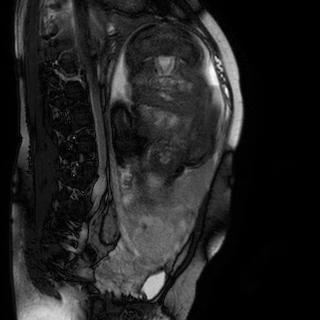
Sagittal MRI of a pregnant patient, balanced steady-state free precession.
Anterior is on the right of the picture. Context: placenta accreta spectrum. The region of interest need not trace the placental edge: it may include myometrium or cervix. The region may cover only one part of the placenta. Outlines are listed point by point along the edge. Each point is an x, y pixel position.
Placenta accreta region of interest: outline (218, 159) (179, 181) (173, 199) (159, 205) (133, 201) (126, 206) (129, 236) (138, 258) (147, 264) (166, 263) (181, 250) (193, 230).
The region is at most about 45% as thick as it is long. It spans about 35% of the picture's height.